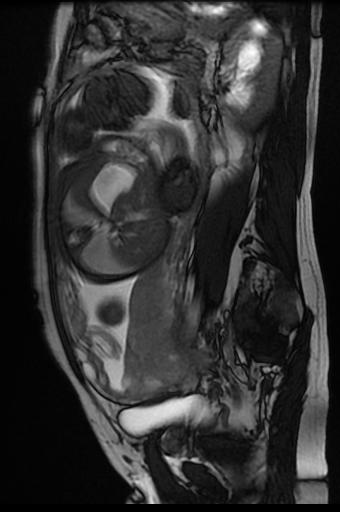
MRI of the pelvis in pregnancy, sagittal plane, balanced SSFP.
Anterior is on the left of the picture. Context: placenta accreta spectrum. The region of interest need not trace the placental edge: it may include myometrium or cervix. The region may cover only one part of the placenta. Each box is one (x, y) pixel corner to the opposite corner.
- The region of interest for placenta accreta spans about 35% of the picture's height.
Position of the region of interest for placenta accreta: box (122, 228) to (198, 404).